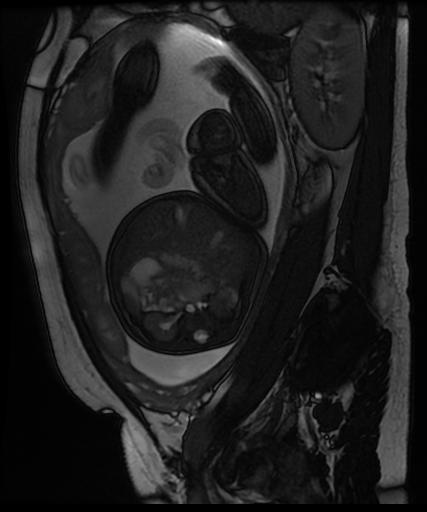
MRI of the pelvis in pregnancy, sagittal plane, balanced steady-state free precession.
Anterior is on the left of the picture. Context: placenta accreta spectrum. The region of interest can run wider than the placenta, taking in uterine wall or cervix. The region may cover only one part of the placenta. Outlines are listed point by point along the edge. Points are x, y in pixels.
The region of interest for placenta accreta fills about 6% of the picture.
Position of the region of interest for placenta accreta: outline (108, 36) (108, 86) (104, 114) (66, 143) (60, 170) (64, 196) (99, 258) (101, 296) (118, 328) (129, 368) (162, 389) (184, 387) (205, 375) (234, 347) (230, 365) (212, 386) (212, 396) (190, 413) (183, 409) (174, 415) (138, 403) (120, 385) (99, 355) (71, 299) (58, 238) (46, 206) (44, 157) (48, 119) (59, 91) (76, 65) (93, 45).